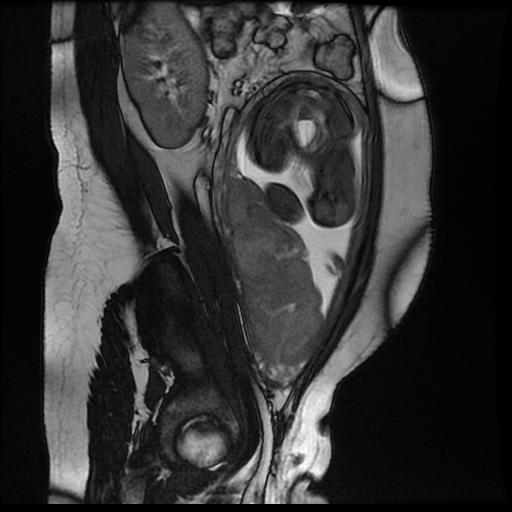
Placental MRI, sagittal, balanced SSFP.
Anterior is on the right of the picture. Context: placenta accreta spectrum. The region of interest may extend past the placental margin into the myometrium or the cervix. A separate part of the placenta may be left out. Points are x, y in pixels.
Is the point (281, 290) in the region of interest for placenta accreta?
Yes, it is inside.
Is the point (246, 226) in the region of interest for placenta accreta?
Yes.
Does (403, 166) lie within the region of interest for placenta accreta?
No, it lies outside the region.